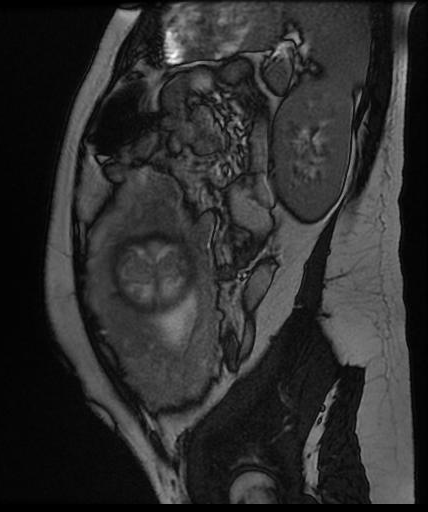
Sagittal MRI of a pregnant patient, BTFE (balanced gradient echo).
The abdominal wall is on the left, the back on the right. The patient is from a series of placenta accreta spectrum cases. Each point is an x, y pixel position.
Position of the maternal bowel: (176, 95) and (118, 122).
Position of the maternal kidney: (302, 153).
Position of the fetal brain: (143, 268).
Position of the placenta: (129, 323).
Position of the iliopsoas muscle: (211, 450).
Position of the gluteal muscle: (341, 470).